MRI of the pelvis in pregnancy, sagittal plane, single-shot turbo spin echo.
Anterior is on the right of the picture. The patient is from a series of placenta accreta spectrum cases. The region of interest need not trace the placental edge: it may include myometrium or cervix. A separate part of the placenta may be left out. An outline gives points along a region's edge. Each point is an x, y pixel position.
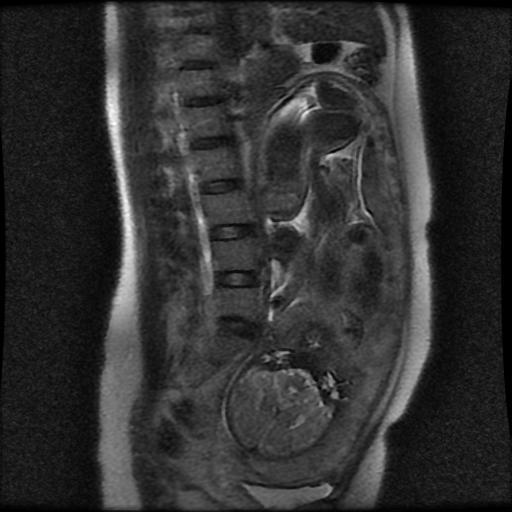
The placental region of interest spans about 70% of the picture's height. At its thickest the region measures about 10% of its long extent.
Placental region of interest: outline 370,137 362,160 362,170 366,194 376,220 386,234 393,288 390,325 377,337 365,359 360,386 351,407 311,459 289,464 264,465 240,461 222,453 237,465 254,470 278,483 320,476 341,460 370,418 394,368 400,335 406,263 396,178 397,161 381,141.